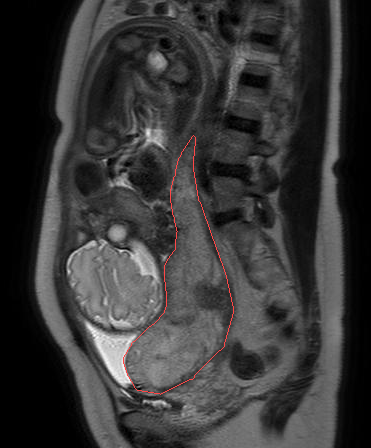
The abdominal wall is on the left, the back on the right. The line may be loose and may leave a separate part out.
Sagittal MRI of the gravid uterus, single-shot turbo spin echo, with an outline drawn in.
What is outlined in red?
The placenta accreta region of interest. It spans about 55% of the picture's height. At its thickest the region measures about 25% of its long extent.